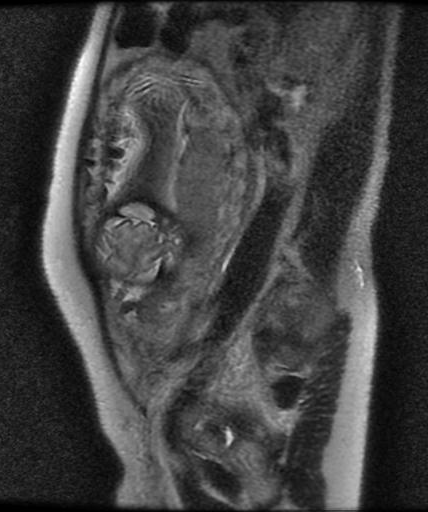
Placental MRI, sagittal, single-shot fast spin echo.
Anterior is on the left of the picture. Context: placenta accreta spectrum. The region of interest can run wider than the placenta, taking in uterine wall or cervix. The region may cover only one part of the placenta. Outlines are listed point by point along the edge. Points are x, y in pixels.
From top to bottom the region of interest for placenta accreta covers roughly 55% of the picture.
{"region of interest for placenta accreta": "outline (208, 85) (244, 126) (250, 208) (199, 321) (177, 352) (153, 361) (117, 354) (105, 327) (111, 300) (139, 306) (155, 286) (171, 284) (186, 262) (177, 170) (193, 110)"}